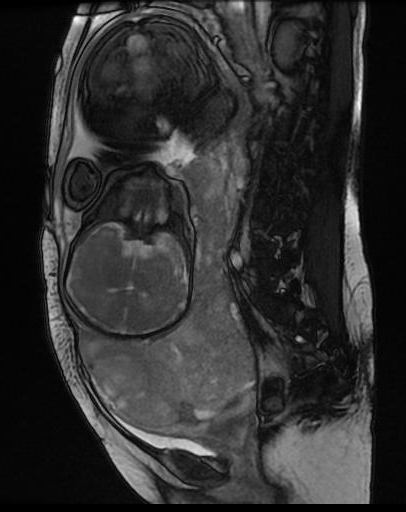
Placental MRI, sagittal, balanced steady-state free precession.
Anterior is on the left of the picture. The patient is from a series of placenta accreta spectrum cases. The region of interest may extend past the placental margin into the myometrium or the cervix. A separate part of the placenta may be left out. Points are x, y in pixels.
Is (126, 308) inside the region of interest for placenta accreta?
No, it is outside.
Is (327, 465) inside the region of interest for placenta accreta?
No.
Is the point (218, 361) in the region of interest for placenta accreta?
Yes.